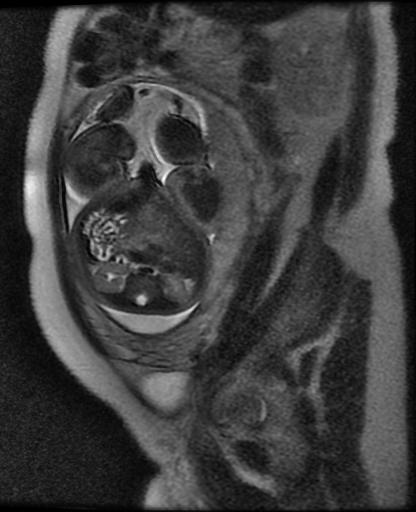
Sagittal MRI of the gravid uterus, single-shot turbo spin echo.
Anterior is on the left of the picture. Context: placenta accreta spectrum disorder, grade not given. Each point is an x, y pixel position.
{"maternal bowel": "(89, 47)", "fetal limb": "(182, 138)", "iliopsoas muscle": "(244, 330)", "myometrium": "(152, 352)", "gluteal muscle": "(343, 379)", "subcutaneous fat": "(377, 447)"}